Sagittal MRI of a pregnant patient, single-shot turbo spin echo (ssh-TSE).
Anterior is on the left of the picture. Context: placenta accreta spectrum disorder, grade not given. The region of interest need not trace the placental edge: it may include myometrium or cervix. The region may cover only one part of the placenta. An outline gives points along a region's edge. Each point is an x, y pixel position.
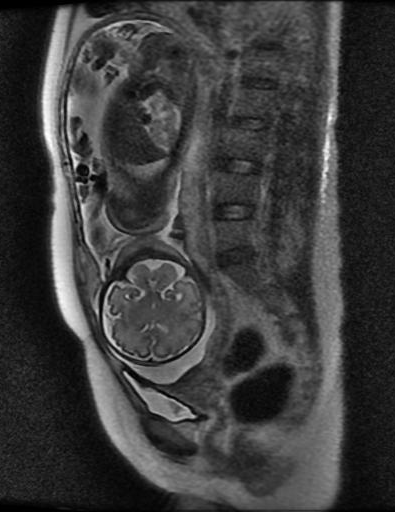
Placental region of interest: outline (203, 74) (212, 82) (212, 120) (204, 189) (205, 226) (232, 329) (216, 366) (223, 400) (208, 409) (184, 403) (162, 388) (174, 384) (201, 364) (219, 322) (212, 286) (187, 249) (187, 230) (179, 201).
From top to bottom the region covers roughly 65% of the picture. It fills about 3% of the picture.